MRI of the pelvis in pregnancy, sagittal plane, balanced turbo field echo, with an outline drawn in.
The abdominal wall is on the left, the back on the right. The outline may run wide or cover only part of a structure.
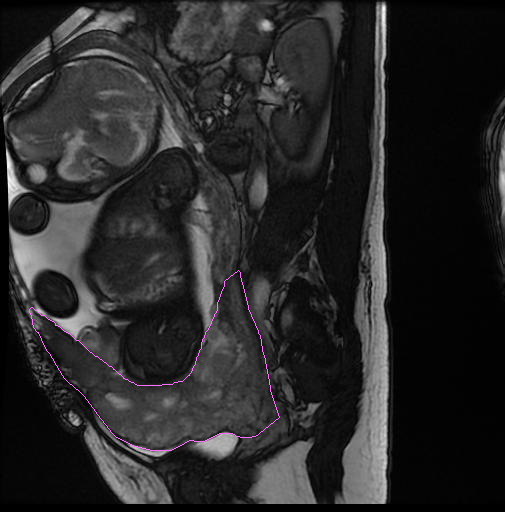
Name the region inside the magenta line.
The placenta accreta region of interest. It takes up about 7% of the picture's area.